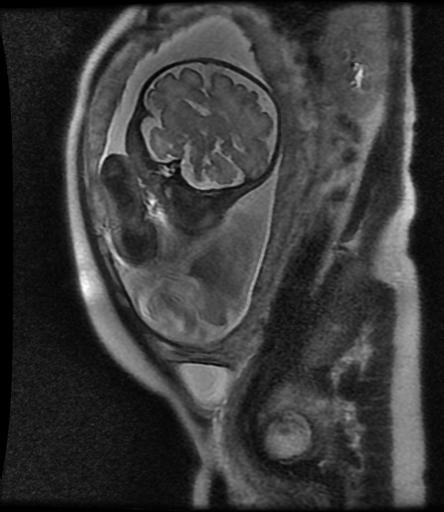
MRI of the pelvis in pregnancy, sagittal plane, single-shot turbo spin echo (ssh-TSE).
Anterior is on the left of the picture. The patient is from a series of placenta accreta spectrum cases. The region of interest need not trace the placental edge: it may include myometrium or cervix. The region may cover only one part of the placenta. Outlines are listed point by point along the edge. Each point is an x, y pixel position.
Placenta accreta region of interest: outline (236, 17) (279, 23) (298, 41) (315, 79) (317, 163) (308, 212) (257, 344) (236, 363) (207, 363) (197, 362) (194, 355) (225, 340) (250, 309) (269, 243) (289, 140) (286, 107).
The region fills about 5% of the picture.